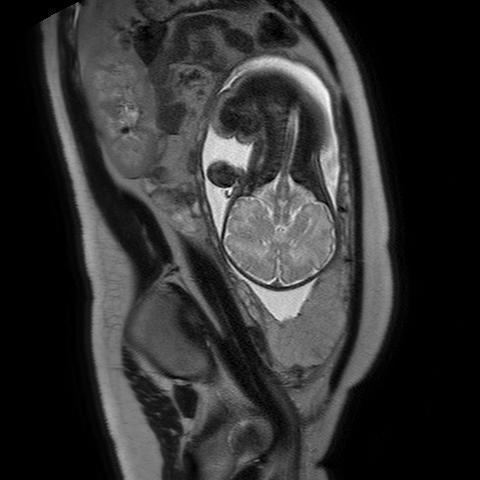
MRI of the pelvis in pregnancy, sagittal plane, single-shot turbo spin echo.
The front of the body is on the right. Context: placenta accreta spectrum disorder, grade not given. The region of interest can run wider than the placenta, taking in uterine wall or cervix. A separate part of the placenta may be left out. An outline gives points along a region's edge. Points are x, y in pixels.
Placenta accreta region of interest: outline 340,246 308,305 292,323 285,324 269,315 249,291 240,296 264,332 276,370 283,377 297,380 324,362 348,320 349,273.
The region is at most about 35% as thick as it is long. It fills about 3% of the picture.